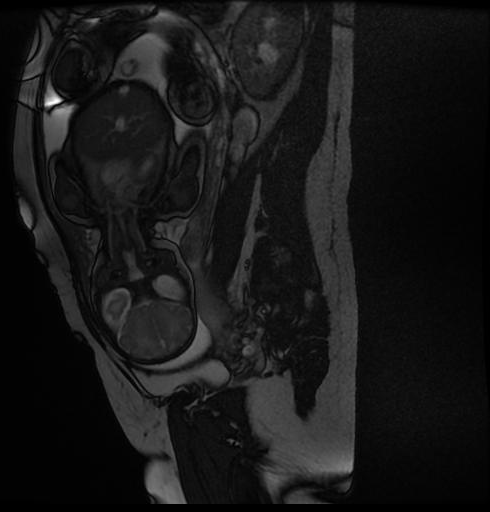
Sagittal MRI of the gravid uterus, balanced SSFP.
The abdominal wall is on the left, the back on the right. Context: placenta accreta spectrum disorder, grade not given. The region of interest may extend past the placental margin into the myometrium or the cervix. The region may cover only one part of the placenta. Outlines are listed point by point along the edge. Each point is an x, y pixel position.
- The placental region of interest fills about 2% of the picture.
- It spans about 45% of the picture's height.
Position of the placental region of interest: outline (218, 132) (225, 134) (229, 139) (203, 264) (215, 291) (227, 304) (231, 314) (224, 342) (220, 348) (212, 351) (212, 335) (199, 312) (196, 278) (181, 247) (181, 239) (192, 217) (203, 203) (207, 186) (209, 146).